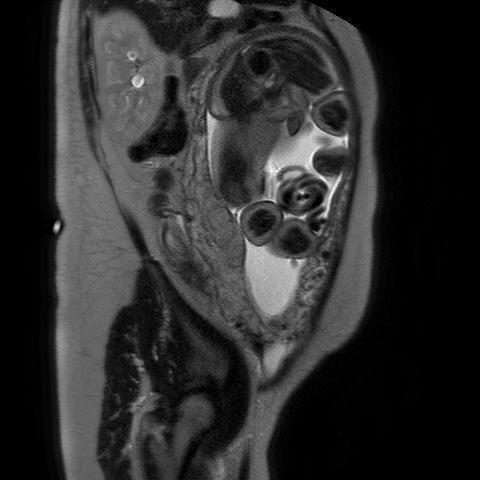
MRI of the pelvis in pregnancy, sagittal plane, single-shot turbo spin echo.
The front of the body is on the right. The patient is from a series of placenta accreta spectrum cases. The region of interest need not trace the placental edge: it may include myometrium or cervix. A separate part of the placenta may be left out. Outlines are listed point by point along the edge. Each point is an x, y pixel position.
The region of interest for placenta accreta takes up about 4% of the picture's area. It spans about 35% of the picture's height.
Position of the region of interest for placenta accreta: outline 197,178 185,181 183,216 191,239 214,266 224,305 237,324 265,340 288,337 303,329 323,290 330,264 327,234 307,260 297,288 282,308 275,316 261,317 243,290 243,229 214,189.